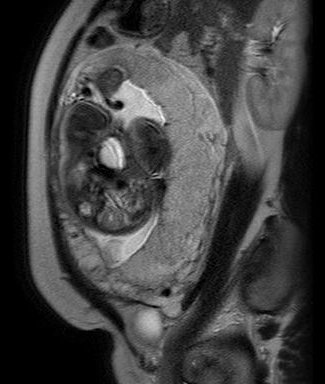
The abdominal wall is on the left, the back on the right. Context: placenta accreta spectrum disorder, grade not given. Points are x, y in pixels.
Placental MRI, sagittal, single-shot turbo spin echo (ssh-TSE).
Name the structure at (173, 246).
Placenta.
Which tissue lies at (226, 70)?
Maternal bowel.
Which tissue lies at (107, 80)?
Fetal limb.